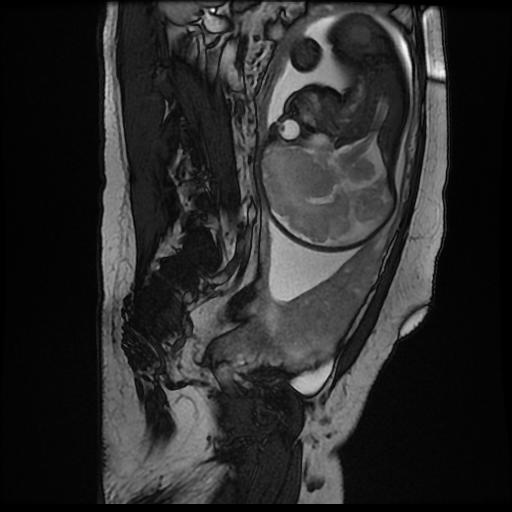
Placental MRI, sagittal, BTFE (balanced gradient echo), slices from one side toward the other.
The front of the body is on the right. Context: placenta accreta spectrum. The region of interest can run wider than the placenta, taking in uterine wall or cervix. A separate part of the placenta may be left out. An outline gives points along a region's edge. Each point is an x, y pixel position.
Image 1: placenta accreta region of interest, outline 391,233 291,302 267,303 225,336 227,357 261,355 296,373 327,361 376,280.
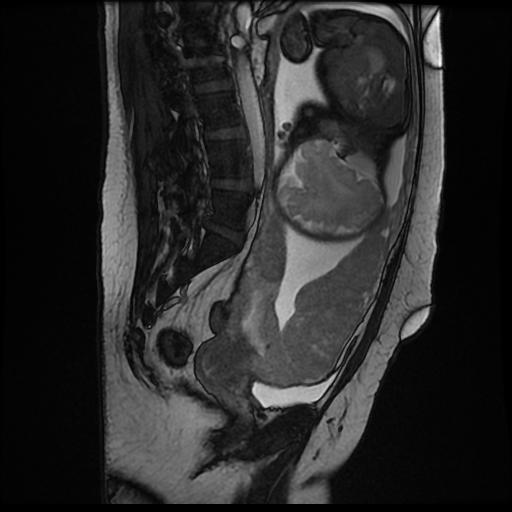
Image 2: region of interest, outline 266,183 251,248 229,300 225,330 217,339 200,345 196,360 199,375 235,389 245,389 257,378 278,387 324,380 373,300 386,258 387,240 382,231 364,239 329,273 299,293 296,312 285,328 278,330 272,300 284,273 285,246 270,209.
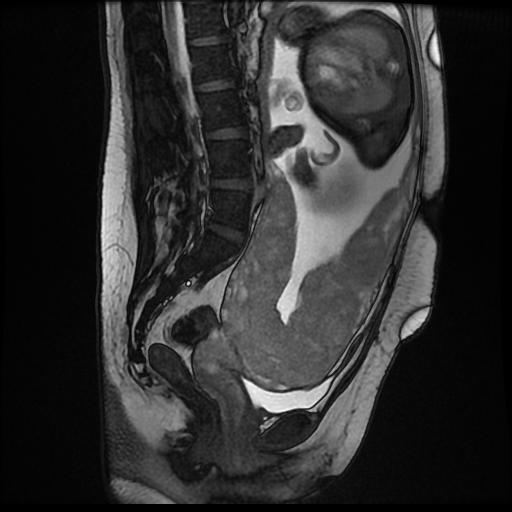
Image 3: region of interest, outline 415,156 402,183 382,197 337,262 306,277 286,326 276,298 292,257 295,200 287,181 275,175 222,301 233,359 249,380 270,389 312,387 341,356 394,255 413,194.
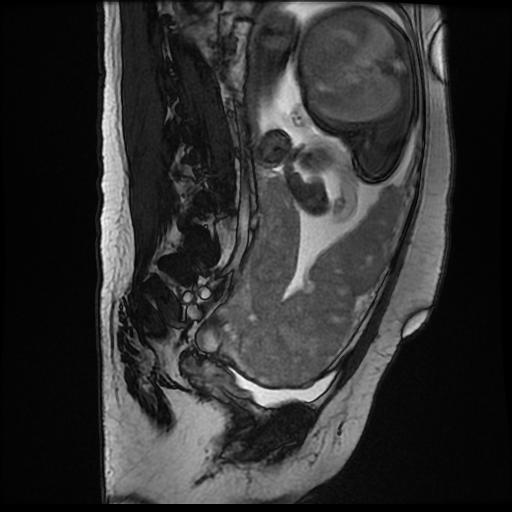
Image 4: region of interest, outline 275,177 259,178 259,230 228,296 223,328 235,366 267,387 309,381 347,345 387,274 403,211 402,194 388,184 362,223 316,259 312,292 280,302 297,262 299,220 290,188.
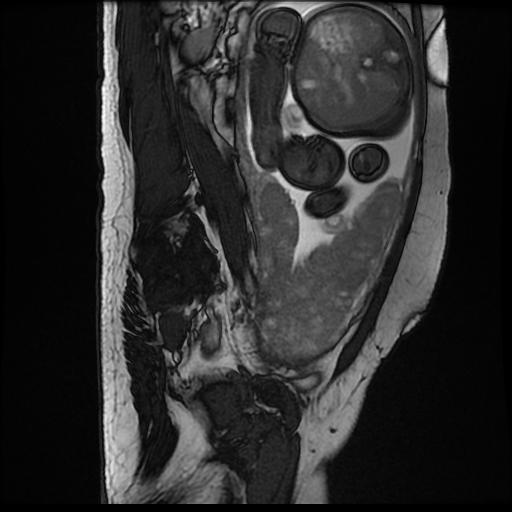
Image 5: region of interest, outline 267,173 251,192 258,349 274,363 299,365 338,343 368,305 401,222 403,199 395,180 379,187 355,209 349,232 316,249 295,278 289,271 297,214.
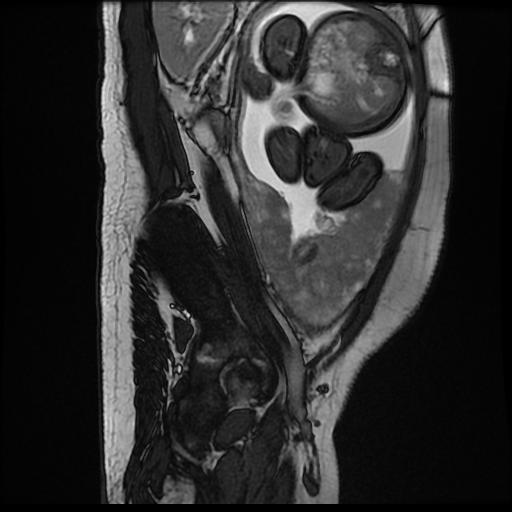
Image 6: region of interest, outline 240,168 251,233 281,301 309,325 331,321 370,278 402,199 397,180 384,170 335,232 306,238 287,257 288,203.
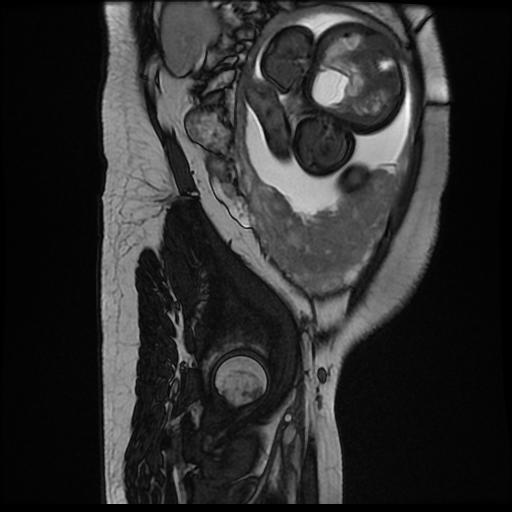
Image 7: region of interest, outline 243,162 241,180 254,229 270,261 308,294 319,296 349,287 384,239 398,178 388,169 378,168 373,179 359,192 346,196 338,208 312,217 293,212 283,195 270,184 261,184.
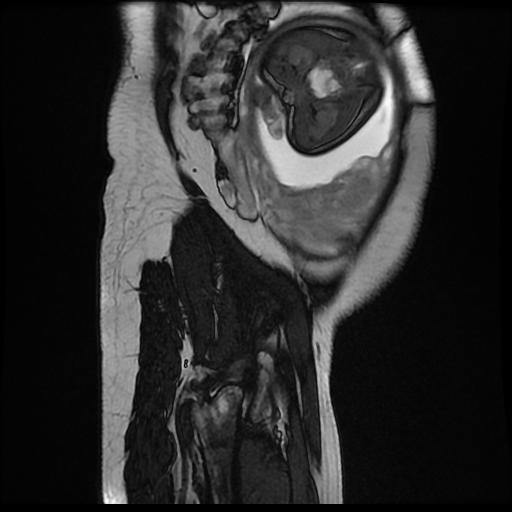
Image 8: region of interest, outline 247,112 242,114 243,145 264,219 278,234 308,252 343,249 380,198 394,160 393,142 381,158 355,165 330,184 291,192 277,181.